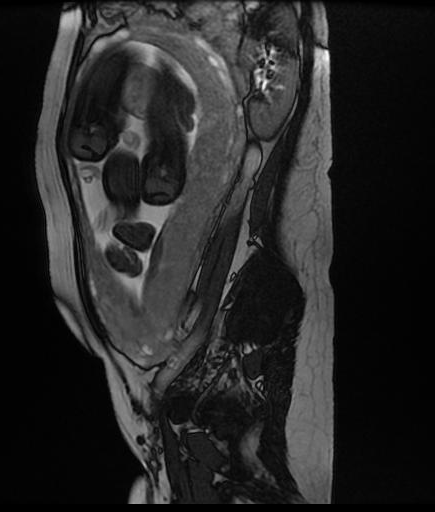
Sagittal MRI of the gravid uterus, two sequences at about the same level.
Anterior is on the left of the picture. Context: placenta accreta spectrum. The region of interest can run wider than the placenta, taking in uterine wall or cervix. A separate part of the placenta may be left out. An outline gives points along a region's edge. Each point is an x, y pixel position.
Image 1, balanced SSFP: placenta accreta region of interest, outline (150, 23) (200, 33) (219, 54) (243, 110) (245, 147) (201, 251) (170, 351) (147, 368) (116, 350) (102, 330) (88, 289) (86, 244) (89, 233) (109, 278) (141, 308) (160, 231) (187, 190) (200, 116) (194, 77) (165, 49) (124, 37) (133, 25).
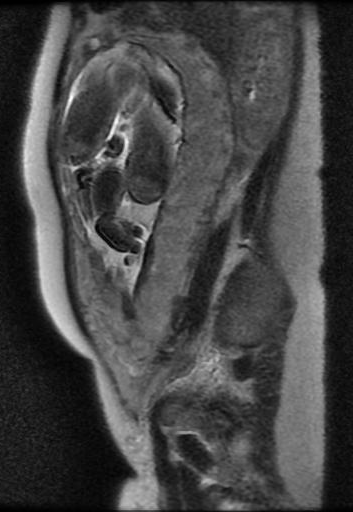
Image 2, single-shot turbo spin echo (ssh-TSE): region of interest, outline (161, 30) (190, 36) (212, 55) (229, 87) (234, 140) (212, 202) (211, 225) (185, 292) (173, 293) (172, 323) (147, 371) (125, 362) (91, 325) (74, 277) (69, 232) (94, 258) (129, 313) (136, 304) (187, 115) (182, 75) (153, 50) (125, 36).